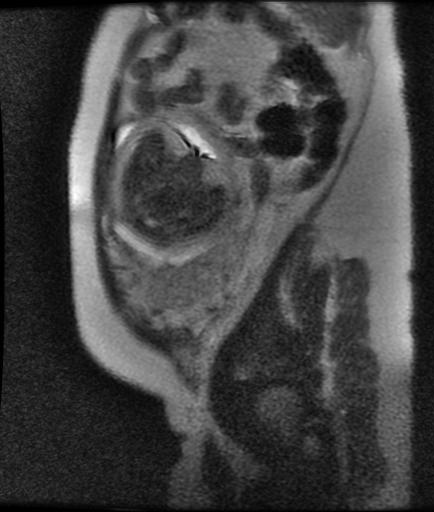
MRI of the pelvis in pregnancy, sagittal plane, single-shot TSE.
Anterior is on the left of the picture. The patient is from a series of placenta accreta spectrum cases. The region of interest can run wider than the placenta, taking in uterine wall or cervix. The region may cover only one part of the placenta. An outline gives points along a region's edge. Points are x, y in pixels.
The region of interest for placenta accreta takes up about 4% of the picture's area.
{"region of interest for placenta accreta": "outline 253,199 235,287 210,325 151,328 108,276 107,220 139,258 178,261 220,240"}